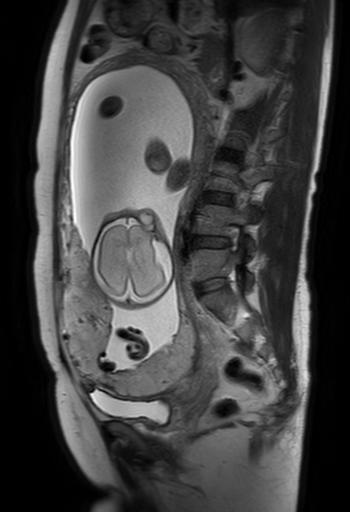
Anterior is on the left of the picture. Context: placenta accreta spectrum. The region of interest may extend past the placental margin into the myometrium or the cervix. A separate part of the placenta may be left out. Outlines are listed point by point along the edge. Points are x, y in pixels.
Placental MRI, sagittal, single-shot turbo spin echo.
The region of interest for placenta accreta spans about 35% of the picture's height.
Position of the region of interest for placenta accreta: outline (67, 219) (88, 261) (96, 291) (107, 302) (109, 324) (100, 361) (114, 373) (128, 371) (171, 345) (180, 308) (179, 273) (212, 367) (203, 397) (186, 400) (114, 393) (90, 382) (68, 354) (59, 311) (60, 231).